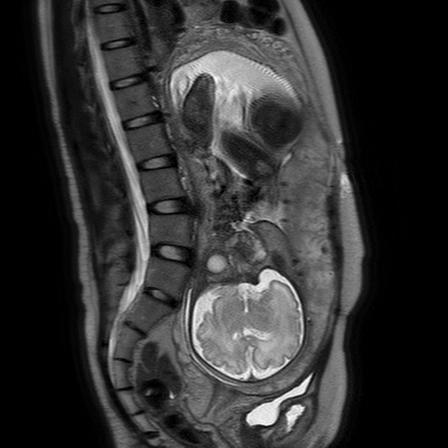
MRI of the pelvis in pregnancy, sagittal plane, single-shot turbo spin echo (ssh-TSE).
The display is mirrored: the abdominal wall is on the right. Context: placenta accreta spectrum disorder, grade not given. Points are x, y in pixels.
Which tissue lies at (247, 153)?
Fetal limb.
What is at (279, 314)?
Fetal brain.
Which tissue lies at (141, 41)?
Maternal vertebral body.
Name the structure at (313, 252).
Placenta.